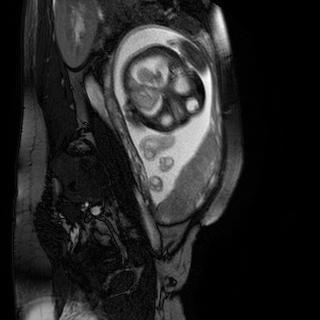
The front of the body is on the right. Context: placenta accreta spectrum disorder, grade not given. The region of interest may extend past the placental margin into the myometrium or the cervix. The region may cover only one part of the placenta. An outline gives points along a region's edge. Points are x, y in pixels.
Sagittal MRI of the gravid uterus, BTFE (balanced gradient echo).
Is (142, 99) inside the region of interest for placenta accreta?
No, it lies outside the region.
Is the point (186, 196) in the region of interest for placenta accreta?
Yes, it lies within the region.
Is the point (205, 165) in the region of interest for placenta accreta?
Yes, it lies within the region.
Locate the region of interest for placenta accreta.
Region of interest for placenta accreta: outline 208,132 196,155 181,172 173,193 156,210 160,223 172,224 188,216 204,199 217,178 221,148 217,136.